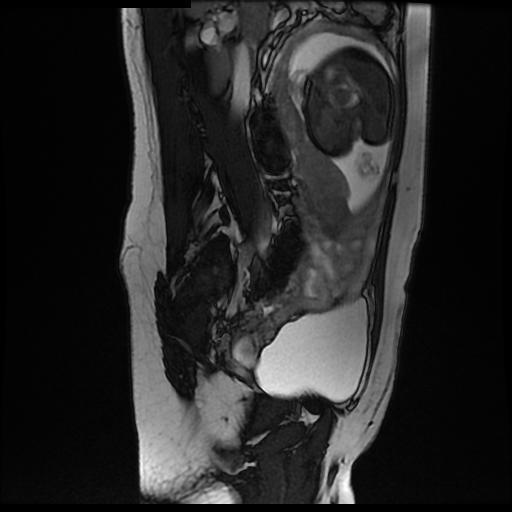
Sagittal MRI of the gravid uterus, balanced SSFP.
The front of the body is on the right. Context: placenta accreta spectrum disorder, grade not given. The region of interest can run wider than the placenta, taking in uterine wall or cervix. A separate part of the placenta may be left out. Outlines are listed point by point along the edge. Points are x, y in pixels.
The region of interest for placenta accreta spans about 35% of the picture's height.
Position of the region of interest for placenta accreta: outline (285, 52) (276, 58) (266, 89) (291, 150) (296, 208) (303, 234) (306, 240) (327, 242) (351, 223) (347, 195) (342, 176) (306, 139) (305, 126) (292, 107) (285, 90).